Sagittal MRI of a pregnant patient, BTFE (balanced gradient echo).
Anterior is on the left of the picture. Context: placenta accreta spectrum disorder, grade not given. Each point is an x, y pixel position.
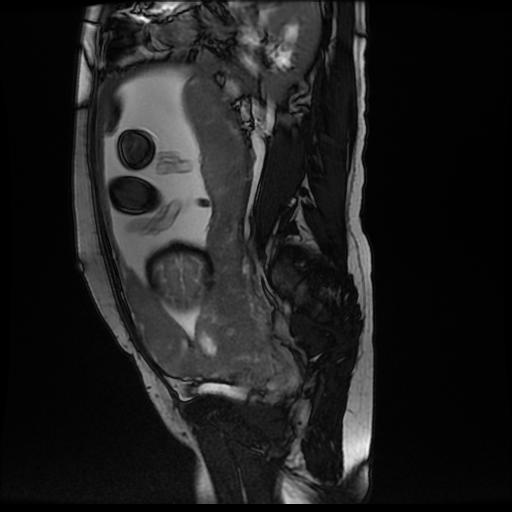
Maternal bowel: (115, 47).
Paraspinal muscle: (322, 120).
Umbilical cord: (167, 163).
Iliopsoas muscle: (287, 183).
Placenta: (230, 214) and (208, 345).
Fetal limb: (167, 281).
Gluteal muscle: (335, 372) and (326, 467).
Hip or thigh muscle: (233, 450).